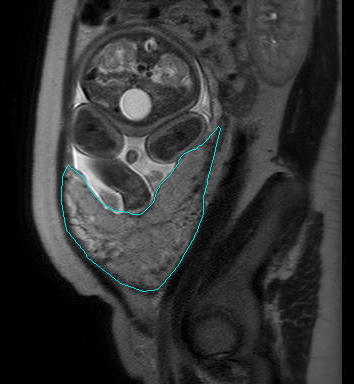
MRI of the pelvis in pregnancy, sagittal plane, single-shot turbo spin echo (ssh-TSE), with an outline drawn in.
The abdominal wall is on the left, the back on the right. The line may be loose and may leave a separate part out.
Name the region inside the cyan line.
The region of interest for placenta accreta. From top to bottom the region covers roughly 40% of the picture. It takes up about 8% of the picture's area.